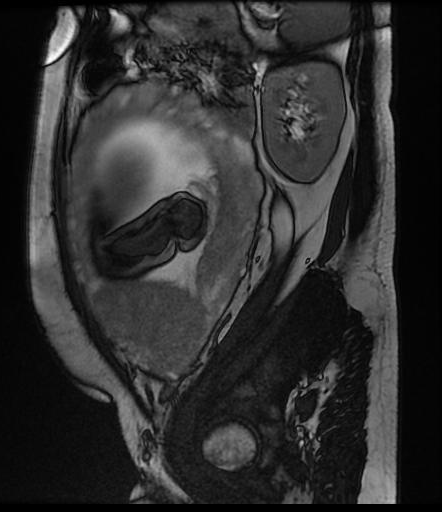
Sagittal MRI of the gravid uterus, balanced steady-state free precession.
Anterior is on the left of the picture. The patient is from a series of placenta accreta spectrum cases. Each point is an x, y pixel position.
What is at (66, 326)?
Subcutaneous fat.
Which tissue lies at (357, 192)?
Paraspinal muscle.
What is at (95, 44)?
Maternal bowel.
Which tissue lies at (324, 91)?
Maternal kidney.
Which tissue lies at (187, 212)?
Fetal limb.